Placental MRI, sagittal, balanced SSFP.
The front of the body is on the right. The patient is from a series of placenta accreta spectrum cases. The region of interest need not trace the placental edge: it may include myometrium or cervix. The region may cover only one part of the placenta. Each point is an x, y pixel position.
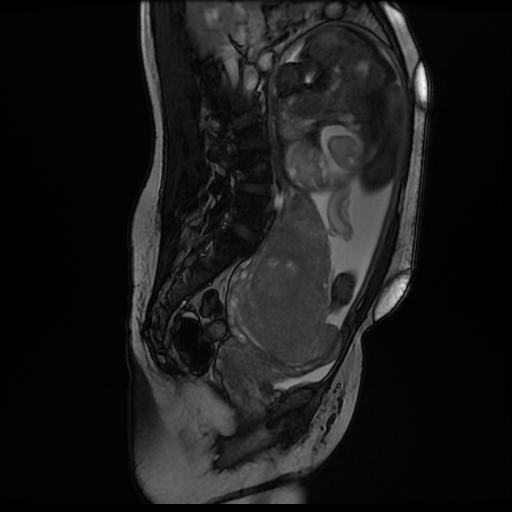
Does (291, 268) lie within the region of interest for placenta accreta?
Yes, it is inside.
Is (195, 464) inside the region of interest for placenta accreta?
No.
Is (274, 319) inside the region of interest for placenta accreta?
Yes, it lies within the region.